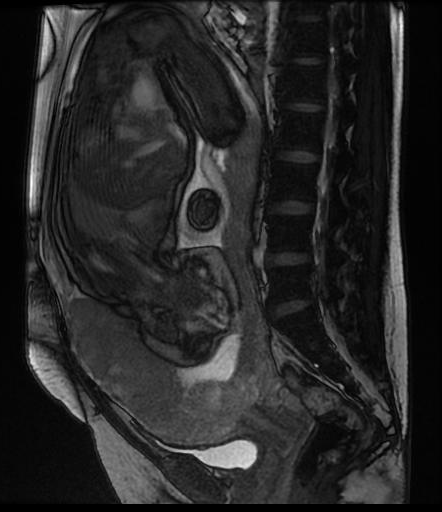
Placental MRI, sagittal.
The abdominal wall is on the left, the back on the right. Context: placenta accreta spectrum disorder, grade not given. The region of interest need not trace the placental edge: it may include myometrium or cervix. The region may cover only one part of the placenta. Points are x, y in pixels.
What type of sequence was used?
Balanced SSFP.
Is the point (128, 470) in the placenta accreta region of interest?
No.
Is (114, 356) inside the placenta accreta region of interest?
Yes.